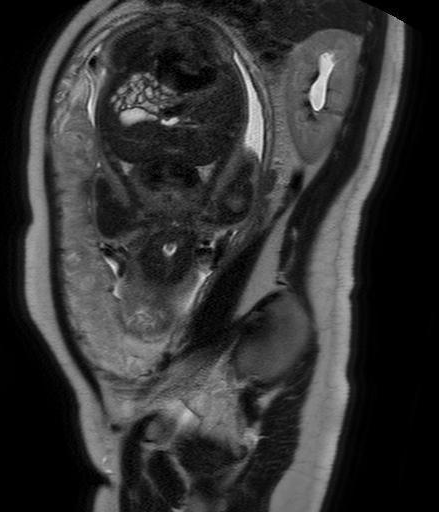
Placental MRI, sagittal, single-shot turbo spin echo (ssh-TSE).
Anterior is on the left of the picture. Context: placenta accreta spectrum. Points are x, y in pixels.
Placenta: (65, 158) and (108, 350).
Fetal trunk: (201, 200).
Paraspinal muscle: (312, 203).
Subcutaneous fat: (327, 285) and (300, 479).